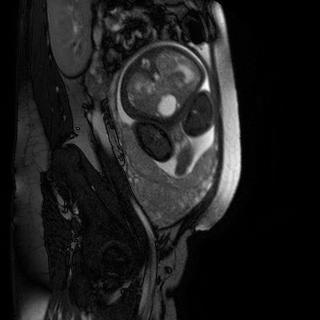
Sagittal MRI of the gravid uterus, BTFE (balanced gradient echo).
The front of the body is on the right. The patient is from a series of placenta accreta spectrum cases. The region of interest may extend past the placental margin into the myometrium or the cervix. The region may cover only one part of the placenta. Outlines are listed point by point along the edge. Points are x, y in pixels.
{"placenta accreta region of interest": "outline 116,121 126,175 138,204 156,228 177,223 207,194 216,170 214,144 200,156 190,174 174,181 142,151 127,126"}
The region takes up about 5% of the picture's area. From top to bottom the region covers roughly 35% of the picture.